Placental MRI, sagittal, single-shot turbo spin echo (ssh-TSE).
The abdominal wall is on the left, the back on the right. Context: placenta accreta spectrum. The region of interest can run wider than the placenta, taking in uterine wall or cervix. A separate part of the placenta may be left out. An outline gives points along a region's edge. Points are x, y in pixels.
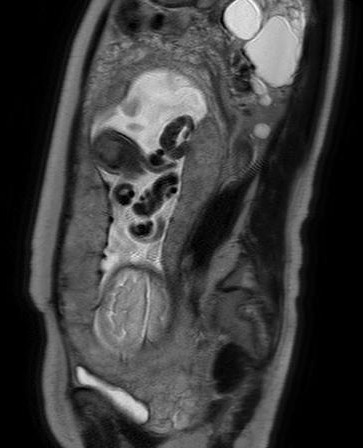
Placental region of interest: outline (214, 115) (222, 151) (212, 188) (184, 241) (180, 271) (205, 372) (195, 399) (175, 412) (135, 389) (107, 381) (82, 362) (61, 308) (62, 233) (77, 143) (88, 124) (89, 150) (109, 212) (92, 301) (93, 336) (97, 344) (121, 358) (141, 358) (154, 352) (170, 331) (173, 313) (171, 282) (162, 250) (164, 234) (177, 208) (193, 127) (201, 118).
Measurements: The region fills about 11% of the picture.